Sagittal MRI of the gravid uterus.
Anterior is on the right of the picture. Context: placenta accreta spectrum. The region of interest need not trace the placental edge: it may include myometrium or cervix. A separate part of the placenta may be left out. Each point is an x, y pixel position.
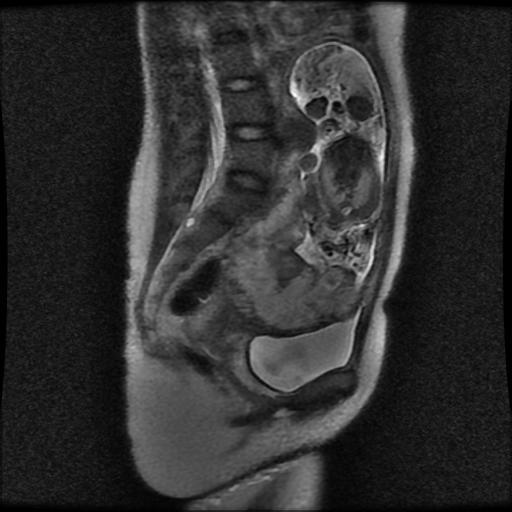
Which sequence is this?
Single-shot fast spin echo.
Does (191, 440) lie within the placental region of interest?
No.
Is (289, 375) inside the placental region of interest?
No, it lies outside the region.
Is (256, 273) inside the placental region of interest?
Yes.